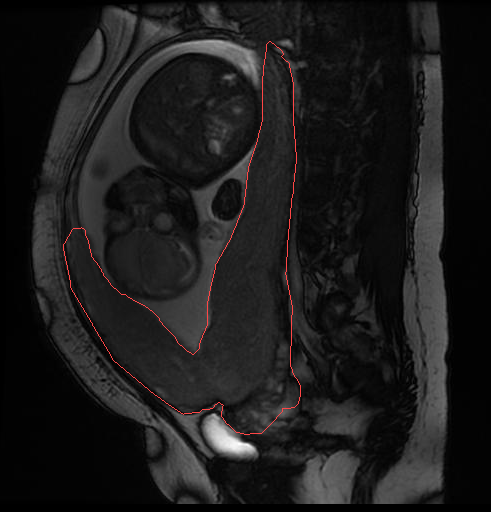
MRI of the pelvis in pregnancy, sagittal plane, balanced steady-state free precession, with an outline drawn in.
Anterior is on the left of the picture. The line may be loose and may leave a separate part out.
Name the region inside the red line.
The region of interest for placenta accreta. It spans about 75% of the picture's height. It takes up about 12% of the picture's area.